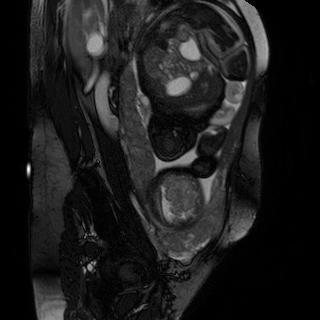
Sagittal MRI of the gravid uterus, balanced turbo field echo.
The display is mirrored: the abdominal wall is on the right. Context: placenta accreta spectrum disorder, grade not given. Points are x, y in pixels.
Position of the fetal trunk: (188, 49) and (169, 105).
Position of the fetal limb: (238, 64).
Position of the iliopsoas muscle: (116, 170).
Position of the gluteal muscle: (53, 193).
Position of the fetal brain: (181, 193).
Position of the placenta: (200, 232) and (172, 245).